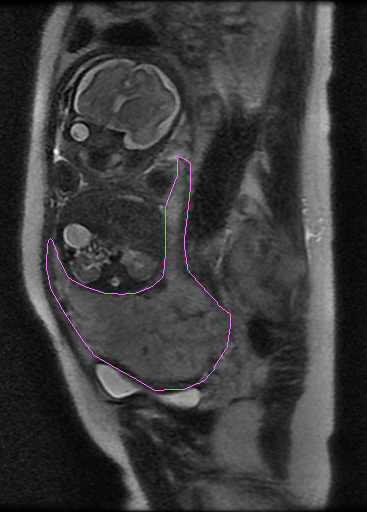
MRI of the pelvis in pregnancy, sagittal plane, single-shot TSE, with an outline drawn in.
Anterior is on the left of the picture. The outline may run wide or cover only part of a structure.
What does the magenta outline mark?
The placenta accreta region of interest. It fills about 8% of the picture.